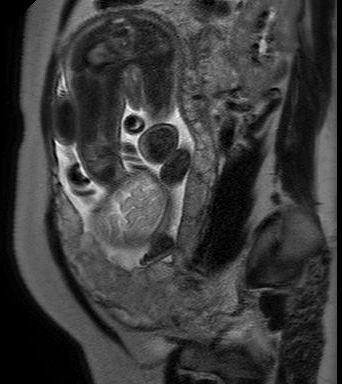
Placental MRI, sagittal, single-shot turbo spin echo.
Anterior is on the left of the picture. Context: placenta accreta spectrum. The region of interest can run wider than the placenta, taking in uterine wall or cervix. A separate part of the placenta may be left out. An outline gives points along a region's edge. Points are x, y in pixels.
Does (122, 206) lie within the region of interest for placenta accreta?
No, it lies outside the region.
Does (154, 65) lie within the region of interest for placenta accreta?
No.
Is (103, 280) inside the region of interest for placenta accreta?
Yes, it lies within the region.
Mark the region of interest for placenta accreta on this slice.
Region of interest for placenta accreta: outline (199, 147) (213, 151) (215, 176) (198, 237) (187, 262) (195, 272) (200, 288) (198, 318) (153, 328) (122, 326) (74, 275) (63, 249) (56, 187) (78, 215) (81, 234) (93, 237) (106, 261) (115, 263) (125, 273) (158, 261) (171, 264) (189, 173).